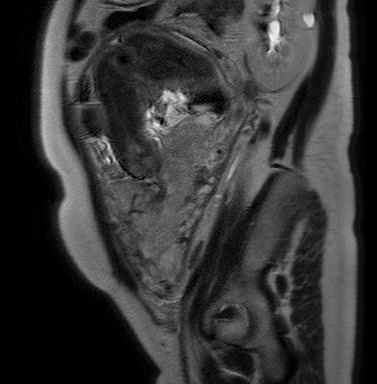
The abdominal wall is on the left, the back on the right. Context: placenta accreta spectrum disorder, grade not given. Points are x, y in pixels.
Sagittal MRI of the gravid uterus, single-shot turbo spin echo.
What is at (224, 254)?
Iliopsoas muscle.
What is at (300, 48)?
Maternal kidney.
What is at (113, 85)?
Fetal trunk.
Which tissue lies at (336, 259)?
Subcutaneous fat.
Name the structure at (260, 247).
Hip bone.